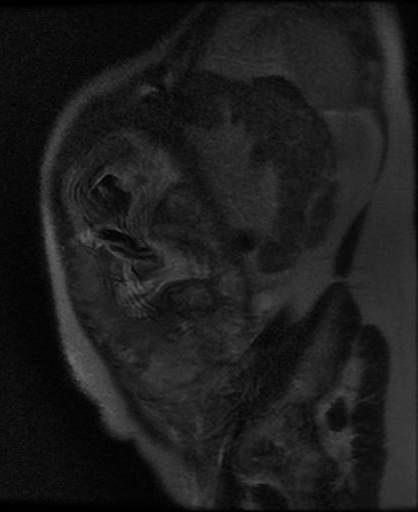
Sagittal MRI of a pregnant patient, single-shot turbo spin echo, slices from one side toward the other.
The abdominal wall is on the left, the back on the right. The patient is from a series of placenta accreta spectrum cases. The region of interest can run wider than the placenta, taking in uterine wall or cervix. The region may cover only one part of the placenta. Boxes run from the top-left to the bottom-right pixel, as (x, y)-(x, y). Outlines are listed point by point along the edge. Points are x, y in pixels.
Image 1: region of interest for placenta accreta, outline (175, 183) (211, 196) (232, 235) (254, 313) (244, 380) (218, 424) (201, 432) (162, 426) (88, 323) (68, 259) (77, 248) (103, 260) (132, 315) (160, 313) (180, 278) (216, 284) (207, 256) (152, 232).
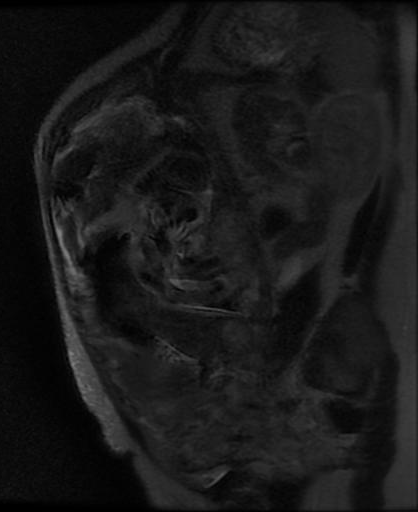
Image 2: region of interest, outline (232, 179) (263, 259) (270, 369) (313, 416) (320, 449) (294, 461) (224, 461) (201, 470) (178, 465) (151, 446) (113, 389) (87, 330) (217, 385) (247, 379) (257, 364) (258, 335) (243, 316) (212, 233) (211, 213).
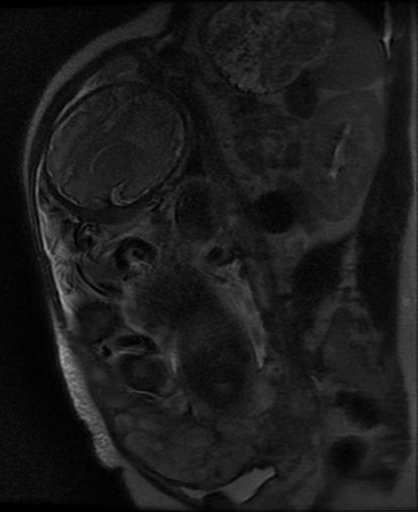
Image 3: region of interest, outline (235, 195) (273, 253) (279, 317) (315, 397) (318, 432) (293, 460) (252, 466) (213, 488) (194, 488) (159, 475) (137, 457) (105, 411) (72, 334) (129, 390) (193, 414) (239, 419) (254, 398) (270, 339) (245, 271).
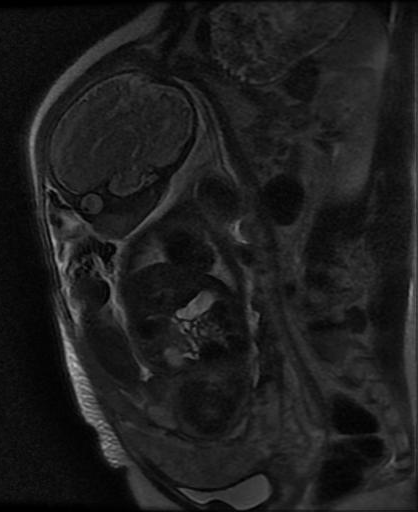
Image 4: region of interest, outline (269, 296) (312, 388) (325, 446) (309, 482) (289, 485) (256, 474) (227, 489) (194, 491) (129, 446) (79, 344) (94, 366) (137, 408) (197, 440) (230, 438) (247, 424) (255, 407) (262, 360) (258, 330).
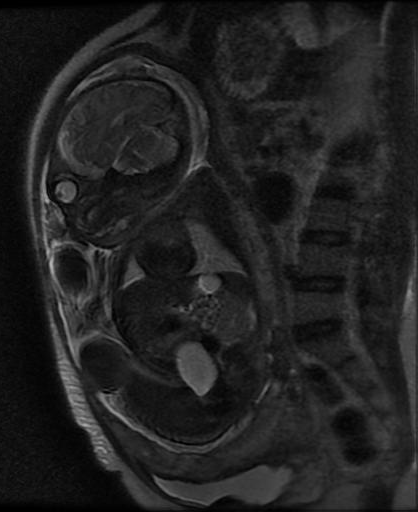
Image 5: region of interest, outline (281, 376) (312, 414) (311, 436) (293, 458) (248, 467) (212, 483) (168, 478) (146, 466) (110, 430) (99, 408) (167, 451) (210, 451) (252, 419).
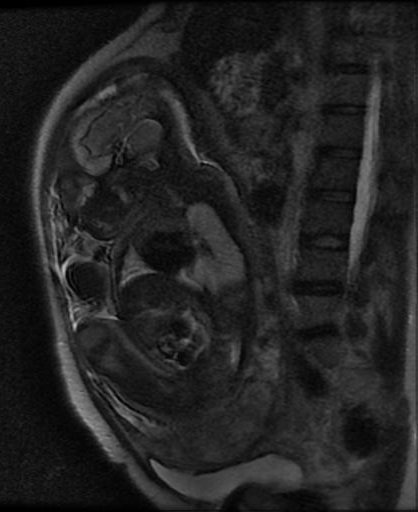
Image 6: region of interest, outline (257, 379) (279, 381) (282, 395) (265, 432) (242, 461) (205, 473) (182, 473) (157, 461) (127, 429) (190, 427) (220, 413).
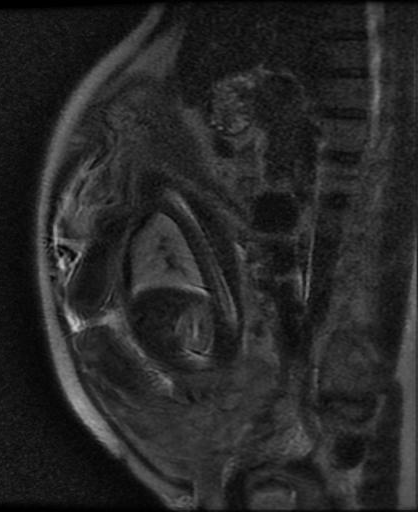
Image 7: region of interest, outline (97, 329) (114, 331) (170, 398) (175, 378) (183, 374) (237, 369) (257, 355) (280, 365) (276, 399) (241, 460) (216, 473) (185, 477) (128, 440) (79, 368) (74, 339).
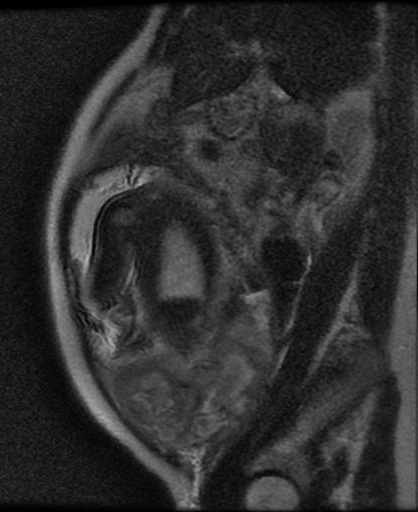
Image 8: region of interest, outline (257, 302) (272, 306) (278, 360) (261, 396) (233, 425) (189, 450) (156, 441) (115, 405) (102, 369) (156, 355) (207, 358) (241, 312).
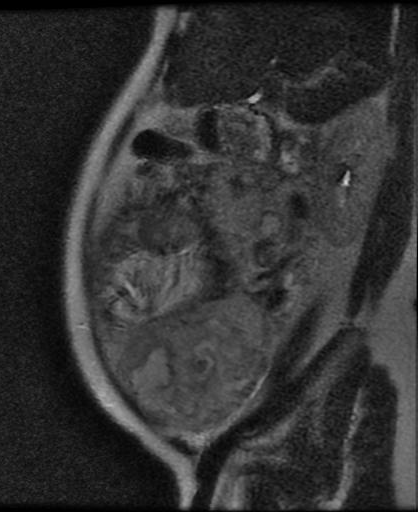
Image 9: region of interest, box (94, 300)-(276, 428).